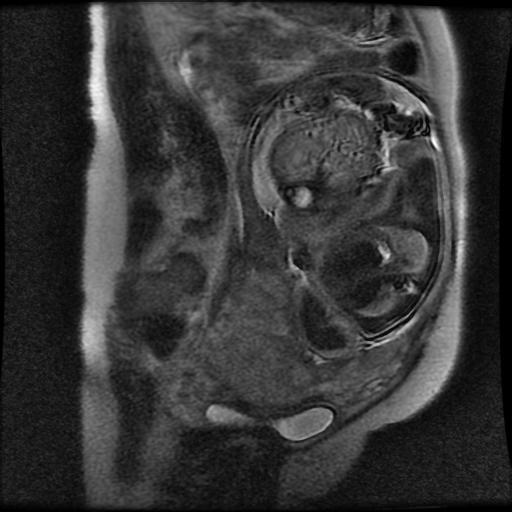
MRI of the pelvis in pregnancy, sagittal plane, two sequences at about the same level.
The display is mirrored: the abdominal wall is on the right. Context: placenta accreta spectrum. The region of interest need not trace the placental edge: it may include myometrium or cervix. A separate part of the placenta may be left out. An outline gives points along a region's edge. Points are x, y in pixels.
Image 1, single-shot turbo spin echo (ssh-TSE): region of interest for placenta accreta, outline 246,201 240,257 201,361 214,396 236,409 276,410 323,400 352,404 377,392 400,372 422,318 413,332 370,352 322,365 312,360 289,321 283,241.
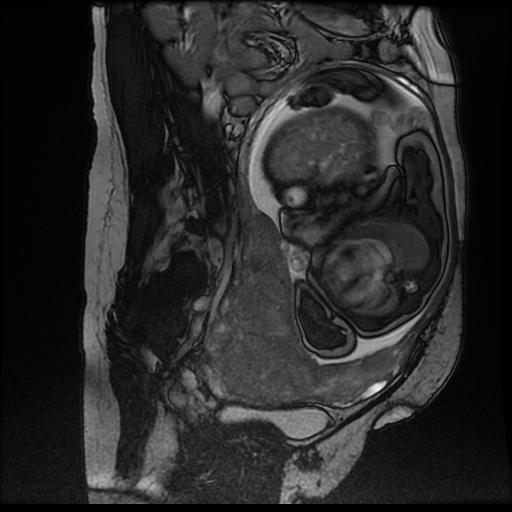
Image 2, BTFE (balanced gradient echo): region of interest, outline 254,198 241,225 227,300 213,336 206,347 186,358 175,375 172,411 194,422 216,418 221,405 280,408 320,402 341,406 366,399 404,371 418,336 418,330 388,349 354,361 325,366 315,362 292,320 288,275 277,232.